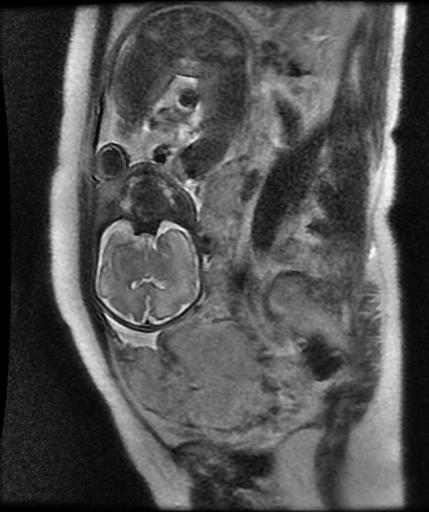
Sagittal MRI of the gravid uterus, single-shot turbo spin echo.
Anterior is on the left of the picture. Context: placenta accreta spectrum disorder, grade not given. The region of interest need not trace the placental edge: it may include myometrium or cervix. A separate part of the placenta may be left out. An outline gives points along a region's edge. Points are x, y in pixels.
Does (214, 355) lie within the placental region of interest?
Yes.
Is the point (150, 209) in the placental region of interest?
No, it lies outside the region.
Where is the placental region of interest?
Placental region of interest: outline (240, 157) (243, 188) (230, 249) (231, 298) (282, 376) (286, 407) (276, 422) (258, 434) (221, 435) (168, 417) (129, 393) (113, 366) (112, 341) (115, 337) (121, 346) (158, 349) (165, 333) (196, 313) (204, 296) (205, 265) (214, 243) (204, 232) (202, 204) (223, 168).